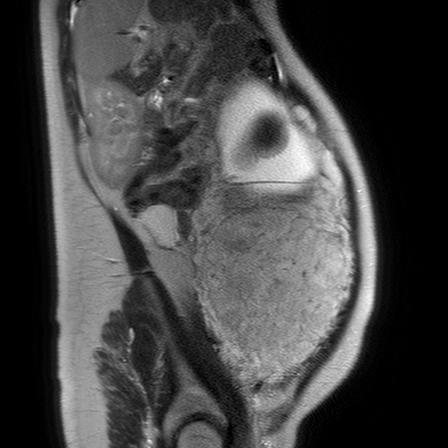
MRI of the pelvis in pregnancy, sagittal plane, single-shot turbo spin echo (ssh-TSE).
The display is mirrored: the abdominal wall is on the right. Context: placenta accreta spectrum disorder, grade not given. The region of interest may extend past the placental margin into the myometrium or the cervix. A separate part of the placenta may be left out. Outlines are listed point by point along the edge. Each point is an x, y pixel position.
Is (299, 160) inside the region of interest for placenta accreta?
No, it is outside.
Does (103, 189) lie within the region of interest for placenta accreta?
No, it is outside.
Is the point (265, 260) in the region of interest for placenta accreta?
Yes, it is inside.
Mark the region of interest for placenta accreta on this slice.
Region of interest for placenta accreta: outline 300,202 228,215 208,236 195,265 215,349 250,387 289,379 324,340 348,293 352,253 344,235.